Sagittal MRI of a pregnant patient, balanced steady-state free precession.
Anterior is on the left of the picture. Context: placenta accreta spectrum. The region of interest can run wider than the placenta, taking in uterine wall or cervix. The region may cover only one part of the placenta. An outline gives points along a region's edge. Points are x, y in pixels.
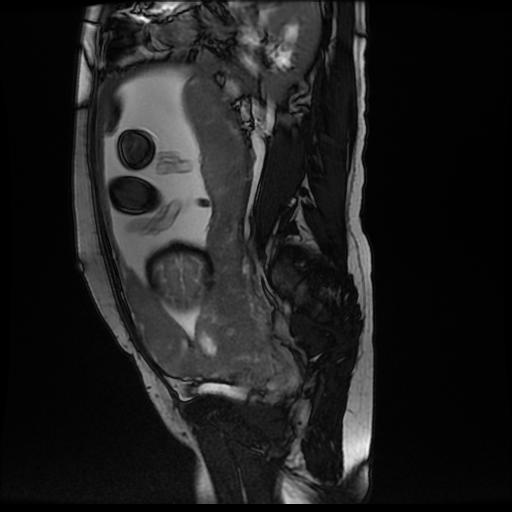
Position of the region of interest for placenta accreta: outline 197,73 214,76 247,138 250,163 240,236 266,296 274,335 292,350 299,367 294,388 285,397 265,396 260,386 247,382 168,375 150,362 127,306 126,267 194,343 196,322 217,281 206,245 214,208 203,171 204,152 185,107 186,84.
The region takes up about 8% of the picture's area. It spans about 65% of the picture's height.